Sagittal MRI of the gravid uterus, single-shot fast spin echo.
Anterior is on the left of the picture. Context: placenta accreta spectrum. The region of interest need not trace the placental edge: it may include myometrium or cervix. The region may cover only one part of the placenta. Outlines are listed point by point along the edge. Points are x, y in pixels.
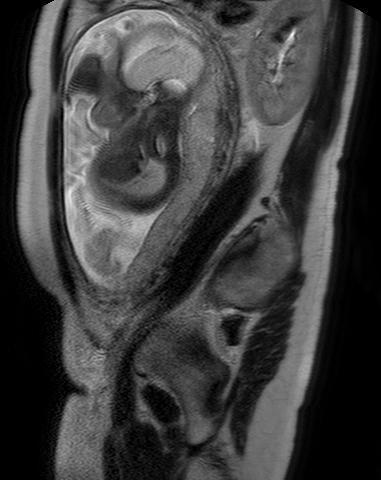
- The placenta accreta region of interest takes up about 5% of the picture's area.
Placenta accreta region of interest: outline 207,31 229,61 238,107 238,127 224,179 177,247 166,277 155,292 122,307 135,254 155,219 187,180 187,118 206,64.